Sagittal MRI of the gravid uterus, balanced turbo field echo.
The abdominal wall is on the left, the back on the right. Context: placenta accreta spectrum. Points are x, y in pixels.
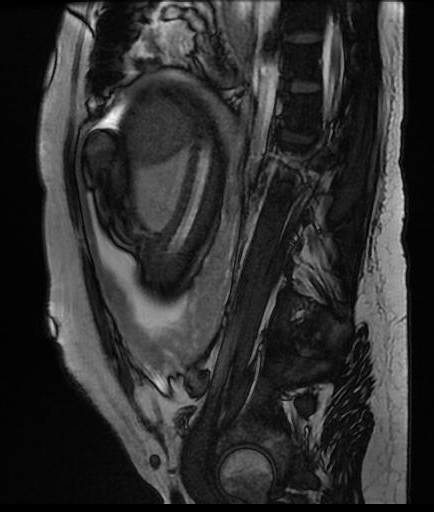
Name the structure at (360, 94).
Paraspinal muscle.
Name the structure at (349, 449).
Gluteal muscle.
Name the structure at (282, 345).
Hip bone.
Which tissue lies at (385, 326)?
Subcutaneous fat.
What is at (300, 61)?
Maternal vertebral body.